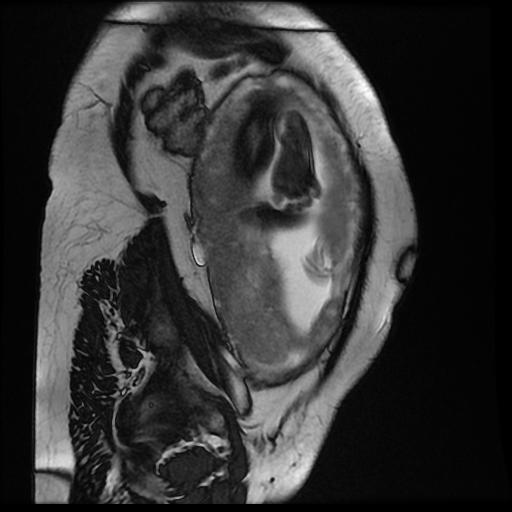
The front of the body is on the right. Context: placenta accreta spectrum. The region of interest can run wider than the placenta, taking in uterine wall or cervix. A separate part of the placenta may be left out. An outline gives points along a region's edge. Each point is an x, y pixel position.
Placental MRI, sagittal, balanced SSFP.
Position of the placenta accreta region of interest: outline (243, 80) (235, 84) (205, 124) (194, 162) (192, 209) (194, 235) (211, 272) (213, 300) (227, 340) (248, 379) (261, 386) (296, 373) (334, 330) (366, 213) (356, 170) (335, 131) (329, 134) (326, 156) (337, 181) (325, 195) (320, 212) (330, 244) (335, 289) (310, 337) (295, 337) (288, 329) (273, 262) (264, 241) (246, 226) (246, 194) (227, 165) (227, 148) (245, 98).
The region spans about 60% of the picture's height.